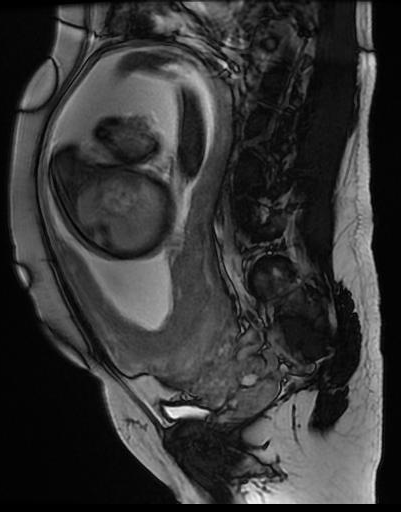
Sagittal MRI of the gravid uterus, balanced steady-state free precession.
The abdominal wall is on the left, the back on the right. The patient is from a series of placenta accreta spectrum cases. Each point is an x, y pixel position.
Position of the paraspinal muscle: (335, 35), (316, 126) and (315, 225).
Position of the amniotic fluid: (92, 88).
Position of the fetal trunk: (132, 212).
Position of the myometrium: (86, 295).
Position of the rectum or sigmoid colon: (311, 336).
Position of the pubic bone: (179, 444).